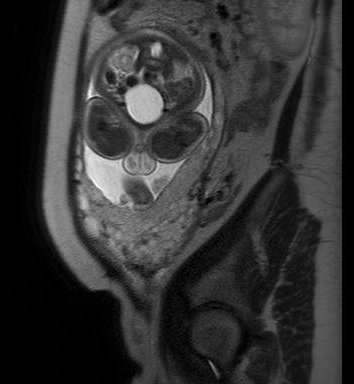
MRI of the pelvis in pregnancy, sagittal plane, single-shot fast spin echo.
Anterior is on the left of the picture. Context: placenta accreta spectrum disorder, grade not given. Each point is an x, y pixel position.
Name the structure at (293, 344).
Gluteal muscle.
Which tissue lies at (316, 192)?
Subcutaneous fat.
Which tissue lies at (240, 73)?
Maternal bowel.
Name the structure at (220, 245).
Iliopsoas muscle.
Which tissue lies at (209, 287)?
Hip bone.